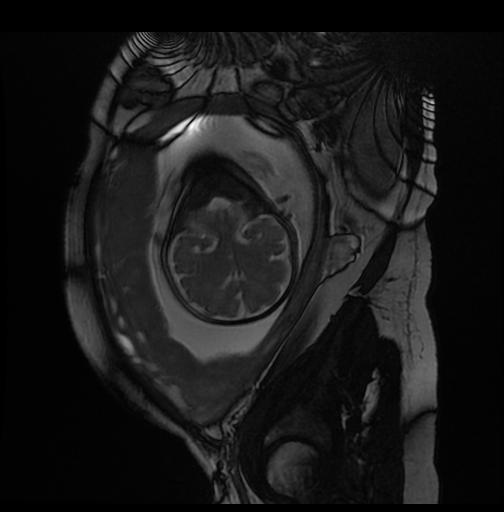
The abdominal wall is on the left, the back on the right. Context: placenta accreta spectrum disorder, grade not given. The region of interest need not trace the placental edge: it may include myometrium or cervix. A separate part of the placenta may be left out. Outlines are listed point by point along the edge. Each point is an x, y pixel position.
Placental MRI, sagittal, balanced SSFP.
Position of the region of interest for placenta accreta: outline 141,154 155,154 157,167 158,204 148,233 147,283 166,323 166,335 205,366 221,359 267,359 216,422 192,425 131,365 107,316 95,276 94,231 104,175 111,158.
At its thickest the region measures about 20% of its long extent.